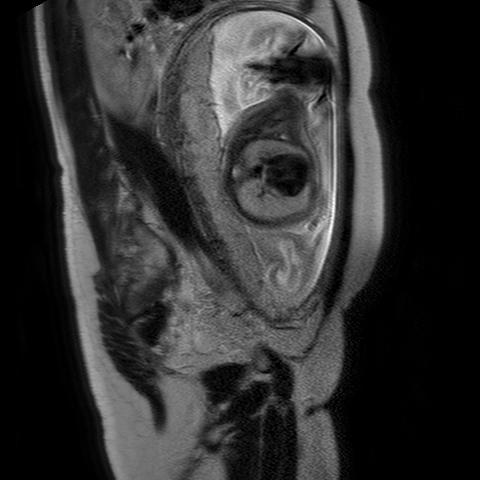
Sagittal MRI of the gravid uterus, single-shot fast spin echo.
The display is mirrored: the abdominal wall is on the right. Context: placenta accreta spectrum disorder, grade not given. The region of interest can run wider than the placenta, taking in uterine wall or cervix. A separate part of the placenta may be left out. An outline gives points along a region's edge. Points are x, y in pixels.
Measurements: The placenta accreta region of interest takes up about 5% of the picture's area. From top to bottom the region covers roughly 65% of the picture.
Placenta accreta region of interest: outline 202,22 183,41 165,80 163,132 239,300 266,319 284,324 265,290 251,244 218,196 220,143 208,100 204,68 208,44.